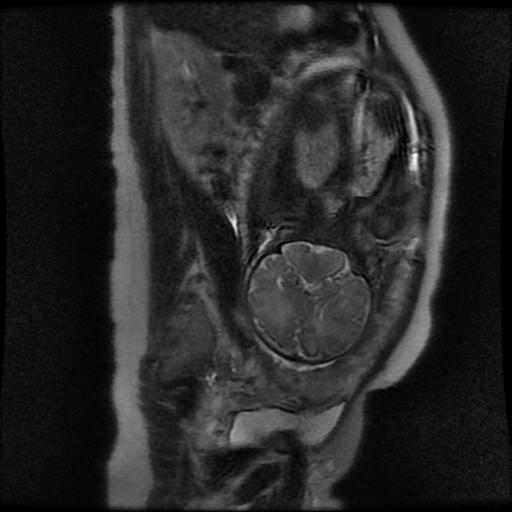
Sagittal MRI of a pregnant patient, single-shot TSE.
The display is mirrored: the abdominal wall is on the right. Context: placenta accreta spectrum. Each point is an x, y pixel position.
{"iliopsoas muscle": "(190, 205)", "fetal brain": "(346, 306)", "subcutaneous fat": "(134, 478)"}